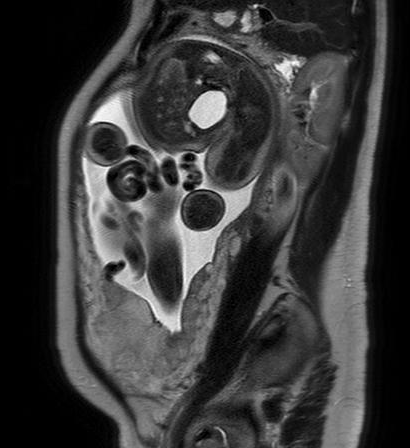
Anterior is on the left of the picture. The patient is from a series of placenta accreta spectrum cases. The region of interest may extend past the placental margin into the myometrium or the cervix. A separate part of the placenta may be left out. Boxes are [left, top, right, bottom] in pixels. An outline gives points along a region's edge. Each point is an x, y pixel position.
Placental MRI, sagittal, two sequences at about the same level.
Image 1, single-shot turbo spin echo: placenta accreta region of interest, outline 219,262 225,263 228,278 192,380 174,395 130,391 89,349 86,323 100,288 113,283 136,295 156,325 178,337 195,277.
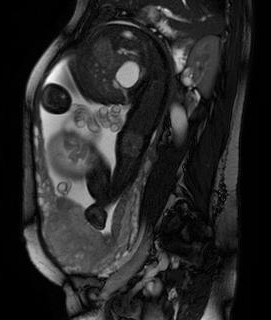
Image 2, balanced turbo field echo: region of interest, box [41, 192, 133, 275].